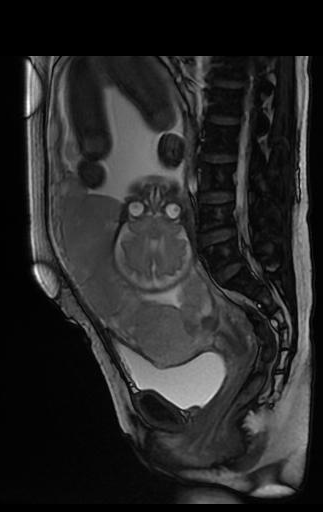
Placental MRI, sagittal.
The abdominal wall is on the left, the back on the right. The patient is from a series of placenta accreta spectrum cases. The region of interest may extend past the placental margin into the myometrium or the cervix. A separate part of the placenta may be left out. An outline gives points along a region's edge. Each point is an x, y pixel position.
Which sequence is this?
Balanced SSFP.
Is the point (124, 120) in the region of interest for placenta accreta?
No, it lies outside the region.
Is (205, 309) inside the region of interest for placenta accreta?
Yes, it lies within the region.
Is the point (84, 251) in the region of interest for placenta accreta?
Yes, it is inside.
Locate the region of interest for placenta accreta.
Region of interest for placenta accreta: outline (60, 174) (76, 178) (86, 194) (116, 199) (117, 225) (110, 256) (116, 272) (138, 296) (180, 309) (182, 287) (194, 274) (200, 256) (210, 277) (247, 316) (255, 341) (246, 358) (231, 361) (218, 350) (207, 350) (183, 365) (158, 369) (109, 331) (89, 307) (56, 242) (51, 179).